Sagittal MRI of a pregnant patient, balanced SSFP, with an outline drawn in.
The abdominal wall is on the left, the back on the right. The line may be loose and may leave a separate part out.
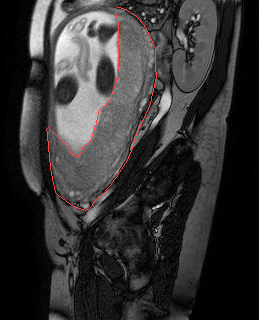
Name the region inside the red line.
The region of interest for placenta accreta. At its thickest the region measures about 20% of its long extent. It fills about 10% of the picture.